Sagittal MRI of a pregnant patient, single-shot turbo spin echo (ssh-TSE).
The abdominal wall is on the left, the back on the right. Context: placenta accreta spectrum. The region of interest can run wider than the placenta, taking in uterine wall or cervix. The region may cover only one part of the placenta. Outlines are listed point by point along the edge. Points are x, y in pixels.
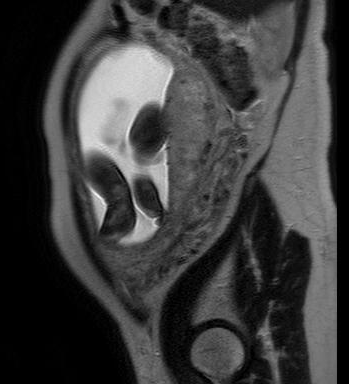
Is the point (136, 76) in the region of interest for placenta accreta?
No, it is outside.
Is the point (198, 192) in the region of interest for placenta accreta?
Yes, it is inside.
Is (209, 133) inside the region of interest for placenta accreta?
Yes, it lies within the region.
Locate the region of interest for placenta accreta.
Region of interest for placenta accreta: outline 183,53 234,116 246,145 214,229 178,266 145,286 127,281 105,260 104,242 121,247 149,242 164,221 171,196 165,99.